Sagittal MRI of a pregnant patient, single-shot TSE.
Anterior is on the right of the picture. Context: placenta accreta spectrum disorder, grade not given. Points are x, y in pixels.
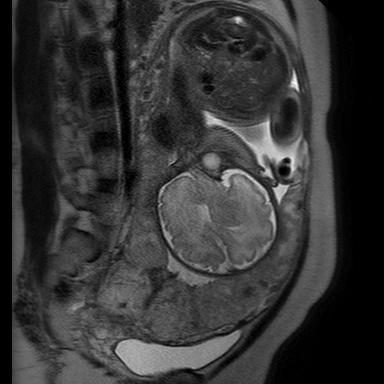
Fetal trunk: (235, 88).
Maternal vertebral body: (101, 99).
Fetal brain: (185, 217) and (253, 224).
Placenta: (163, 325).